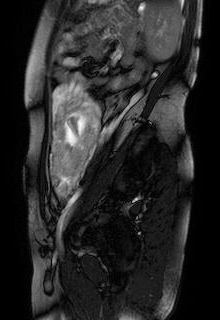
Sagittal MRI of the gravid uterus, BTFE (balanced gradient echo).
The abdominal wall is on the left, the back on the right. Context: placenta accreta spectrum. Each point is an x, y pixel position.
Maternal kidney: (150, 23).
Placenta: (90, 134) and (79, 162).
Hip bone: (154, 153).
Gluteal muscle: (159, 232) and (152, 273).